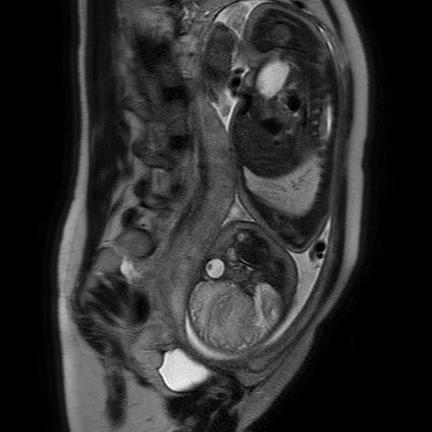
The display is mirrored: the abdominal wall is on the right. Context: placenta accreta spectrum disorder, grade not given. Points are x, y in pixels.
MRI of the pelvis in pregnancy, sagittal plane, single-shot turbo spin echo (ssh-TSE).
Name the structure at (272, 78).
Fetal trunk.
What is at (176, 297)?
Placenta.
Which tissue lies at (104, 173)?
Paraspinal muscle.
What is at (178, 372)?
Maternal bladder.
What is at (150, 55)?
Maternal vertebral body.